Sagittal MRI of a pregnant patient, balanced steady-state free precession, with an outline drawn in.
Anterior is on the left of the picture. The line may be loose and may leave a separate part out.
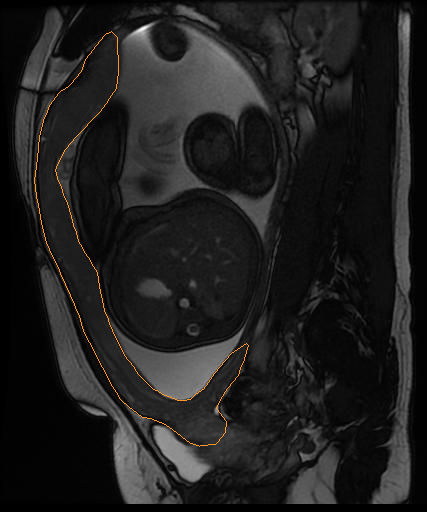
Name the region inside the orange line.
The placental region of interest. It takes up about 7% of the picture's area. From top to bottom the region covers roughly 80% of the picture.